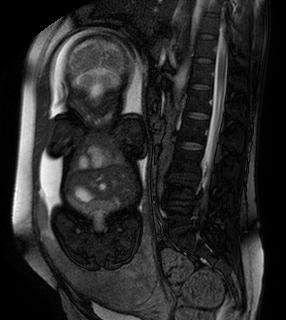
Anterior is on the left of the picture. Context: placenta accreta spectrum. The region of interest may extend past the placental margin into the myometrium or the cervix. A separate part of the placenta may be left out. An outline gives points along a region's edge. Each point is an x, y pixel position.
Sagittal MRI of a pregnant patient, BTFE (balanced gradient echo).
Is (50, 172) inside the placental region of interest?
No, it is outside.
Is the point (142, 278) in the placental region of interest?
Yes.
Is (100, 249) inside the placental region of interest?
No, it lies outside the region.
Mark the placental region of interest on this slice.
Placental region of interest: outline 150,188 158,269 167,288 168,303 164,311 124,313 81,295 49,260 40,243 36,223 37,191 38,189 42,200 42,217 58,251 74,268 84,273 95,273 120,268 134,261 146,230 143,210.